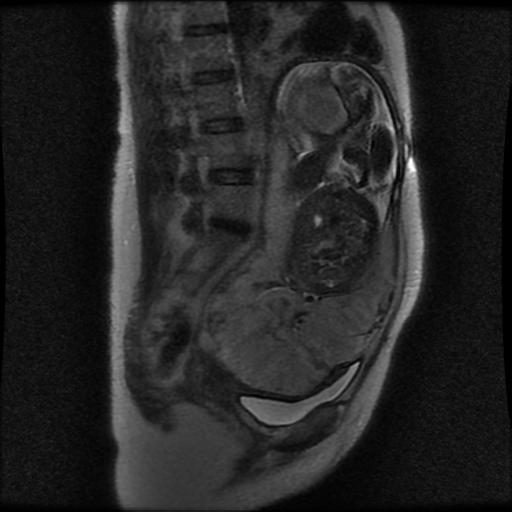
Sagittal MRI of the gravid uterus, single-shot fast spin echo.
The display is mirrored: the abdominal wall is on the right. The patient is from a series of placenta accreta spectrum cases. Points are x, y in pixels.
{"maternal bowel": "(322, 38)", "maternal vertebral body": "(216, 100)", "fetal limb": "(380, 148)", "placenta": "(317, 327)", "cervix": "(210, 374)", "gluteal muscle": "(199, 468)"}